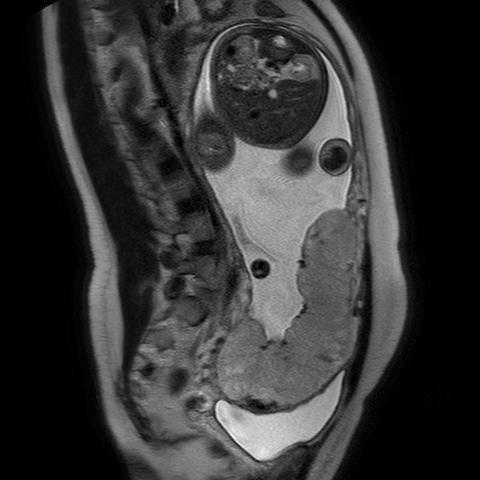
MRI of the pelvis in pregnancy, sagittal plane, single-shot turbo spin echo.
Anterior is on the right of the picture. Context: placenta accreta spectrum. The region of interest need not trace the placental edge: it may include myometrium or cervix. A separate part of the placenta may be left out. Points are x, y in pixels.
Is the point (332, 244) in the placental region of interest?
Yes, it is inside.
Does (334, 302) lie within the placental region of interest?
Yes.
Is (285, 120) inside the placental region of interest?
No.